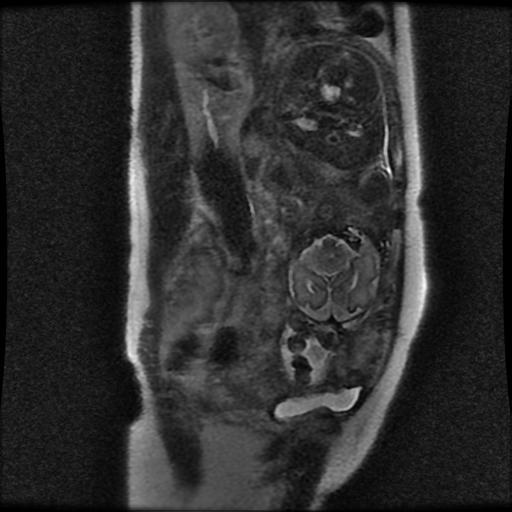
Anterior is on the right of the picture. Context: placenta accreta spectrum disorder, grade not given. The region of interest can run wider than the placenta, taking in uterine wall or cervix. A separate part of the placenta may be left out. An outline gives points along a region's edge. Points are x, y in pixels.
Sagittal MRI of the gravid uterus, single-shot TSE.
From top to bottom the placenta accreta region of interest covers roughly 45% of the picture. It fills about 5% of the picture.
Position of the placenta accreta region of interest: outline 261,182 254,187 253,255 228,382 258,400 363,385 385,344 390,286 398,264 397,235 389,241 379,292 370,312 360,328 347,332 342,348 329,360 327,377 317,386 288,385 278,345 286,320 286,240 277,208.